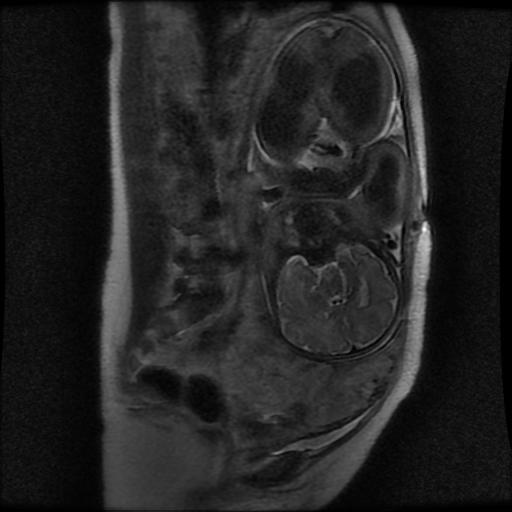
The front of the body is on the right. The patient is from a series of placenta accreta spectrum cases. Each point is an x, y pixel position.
Sagittal MRI of a pregnant patient, single-shot TSE.
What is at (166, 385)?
Rectum or sigmoid colon.
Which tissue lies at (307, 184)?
Fetal face or neck.
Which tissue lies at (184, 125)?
Maternal vertebral body.
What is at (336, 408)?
Placenta.